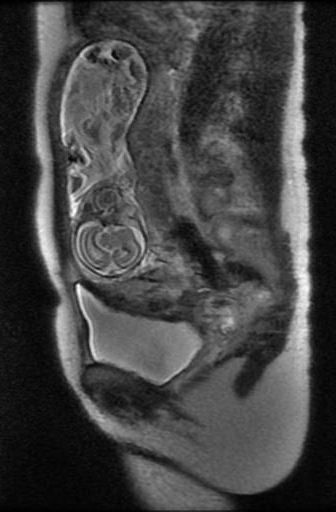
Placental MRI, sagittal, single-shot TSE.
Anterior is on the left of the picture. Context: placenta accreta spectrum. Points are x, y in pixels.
Position of the fetal brain: (86, 254).
Position of the maternal bladder: (144, 342).
Position of the subcutaneous fat: (277, 390).
Position of the pubic bone: (123, 394).